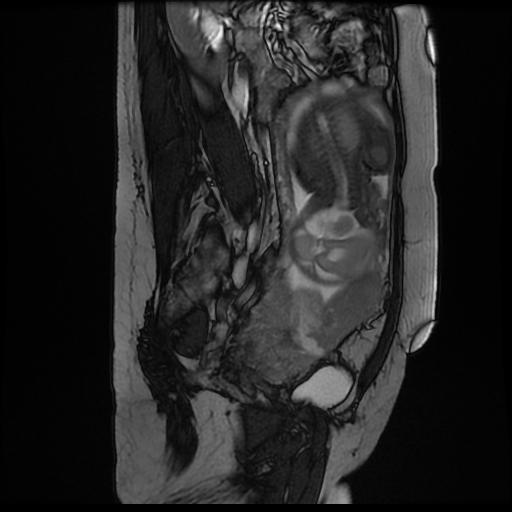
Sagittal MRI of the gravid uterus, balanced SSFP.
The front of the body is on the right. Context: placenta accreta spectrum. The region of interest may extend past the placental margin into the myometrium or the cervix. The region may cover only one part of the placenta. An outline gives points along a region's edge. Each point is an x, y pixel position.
Placental region of interest: outline 278,162 276,182 283,231 279,254 261,296 240,320 229,356 249,382 261,378 284,386 296,383 310,366 337,360 339,344 378,316 385,282 379,270 352,281 322,303 315,292 285,285 289,260 286,236 293,204 286,174.
Measurements: The region is at most about 40% as thick as it is long.